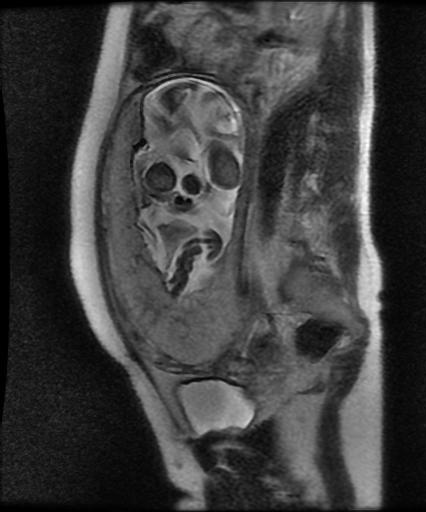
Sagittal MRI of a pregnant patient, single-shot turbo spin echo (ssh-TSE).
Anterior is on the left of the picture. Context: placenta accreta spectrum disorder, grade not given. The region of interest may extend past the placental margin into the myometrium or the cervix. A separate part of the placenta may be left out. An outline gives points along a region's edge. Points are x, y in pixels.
From top to bottom the region of interest for placenta accreta covers roughly 55% of the picture.
Region of interest for placenta accreta: outline 145,90 141,132 131,158 131,182 138,238 155,271 166,286 192,295 213,277 237,242 236,258 241,258 244,322 231,348 211,371 173,371 155,361 138,345 115,303 103,237 108,146 119,115.